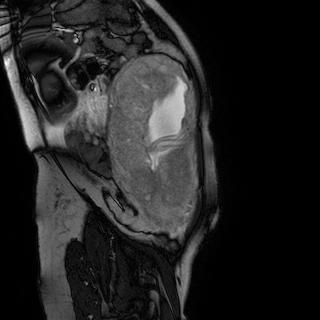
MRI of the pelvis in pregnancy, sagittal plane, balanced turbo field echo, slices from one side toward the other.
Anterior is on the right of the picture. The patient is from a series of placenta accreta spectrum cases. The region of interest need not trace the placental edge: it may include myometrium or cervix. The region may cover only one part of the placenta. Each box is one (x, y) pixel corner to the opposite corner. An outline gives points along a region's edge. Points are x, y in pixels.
Image 1: placental region of interest, box (108, 53) to (199, 242).
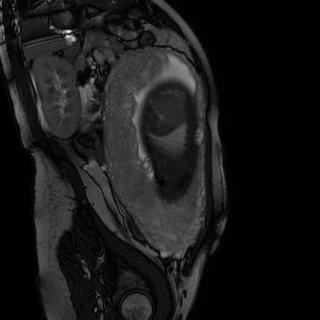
Image 2: region of interest, outline 156,45 138,46 124,53 108,76 103,117 104,166 112,192 133,217 150,245 158,249 163,257 173,258 183,255 194,243 203,226 204,143 200,147 199,167 190,192 172,203 162,202 149,185 136,158 135,132 130,122 134,111 132,95 157,76 168,58 164,46.
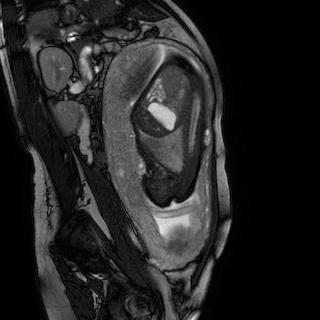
Image 3: region of interest, outline 145,41 125,45 108,67 102,108 102,136 113,187 147,258 162,271 185,266 168,256 165,244 141,198 134,169 134,140 119,95 119,87 126,71 148,50 150,42.
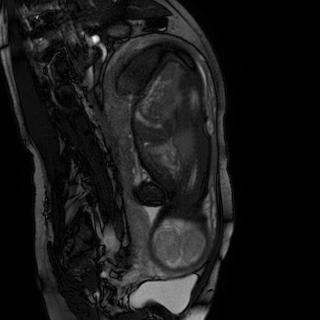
Image 4: region of interest, outline 148,37 128,39 111,57 104,75 104,104 105,115 120,155 124,204 134,262 142,273 165,279 148,259 145,247 149,232 148,217 131,195 127,108 112,87 121,64 146,44.
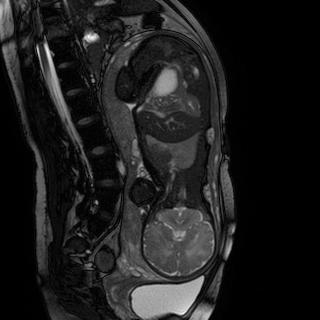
Image 5: region of interest, outline 134,35 118,47 106,65 101,93 109,129 126,166 120,231 121,251 117,257 117,270 103,277 110,301 123,297 138,282 159,281 157,275 142,260 138,249 138,213 127,197 136,166 130,153 132,125 127,108 114,93 115,73 122,58 135,43.
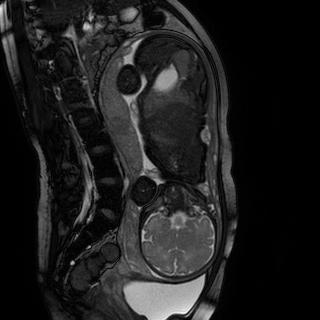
Image 6: region of interest, outline 128,42 117,48 106,64 100,82 98,102 124,178 117,242 133,272 150,279 138,249 137,209 128,196 128,187 140,169 141,154 126,104 119,95 115,82 121,56 129,51.
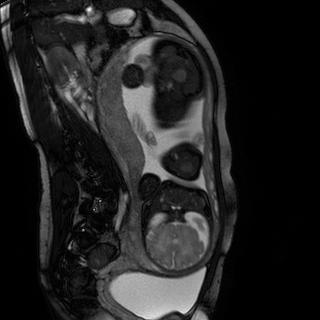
Image 7: region of interest, outline 124,46 113,53 98,75 97,117 106,146 118,165 130,195 122,225 123,245 130,262 153,271 141,244 140,202 137,196 137,182 144,159 121,104.
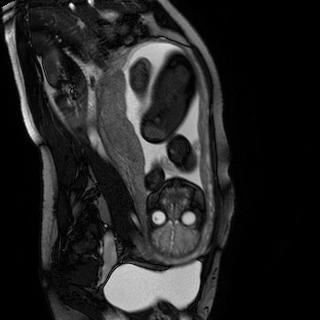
Image 8: region of interest, outline 124,51 115,55 99,82 97,120 101,137 125,179 146,246 143,157 125,116 121,72.
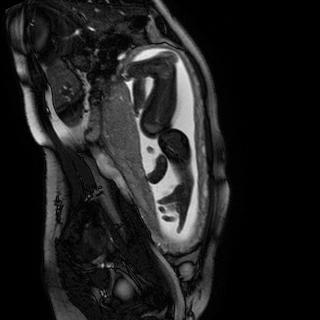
Image 9: region of interest, outline 117,78 109,79 105,95 102,112 104,137 152,232 161,235 154,215 151,192 139,159 137,132 127,90 124,83.